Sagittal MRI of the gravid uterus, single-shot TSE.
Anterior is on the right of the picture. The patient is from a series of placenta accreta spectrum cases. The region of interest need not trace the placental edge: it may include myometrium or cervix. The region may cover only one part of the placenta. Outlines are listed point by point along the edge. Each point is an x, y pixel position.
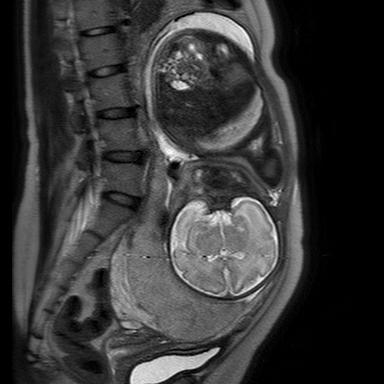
The placenta accreta region of interest fills about 8% of the picture.
Position of the placenta accreta region of interest: outline 158,151 153,152 141,213 114,254 113,306 118,319 136,330 105,341 105,352 115,365 220,341 256,311 247,305 217,305 196,298 172,276 161,248 166,181.